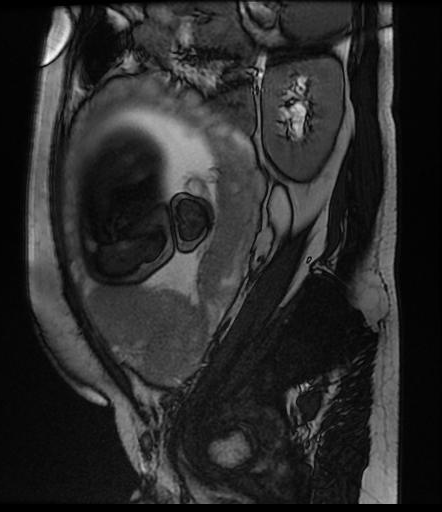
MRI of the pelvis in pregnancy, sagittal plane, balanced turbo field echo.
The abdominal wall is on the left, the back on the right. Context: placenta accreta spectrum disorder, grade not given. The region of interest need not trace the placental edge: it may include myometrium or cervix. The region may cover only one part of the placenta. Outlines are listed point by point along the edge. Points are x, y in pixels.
The placental region of interest takes up about 7% of the picture's area.
Placental region of interest: outline 214,121 238,134 263,180 254,256 190,375 159,386 122,364 91,295 95,285 127,283 162,287 191,306 198,297 196,272 217,223.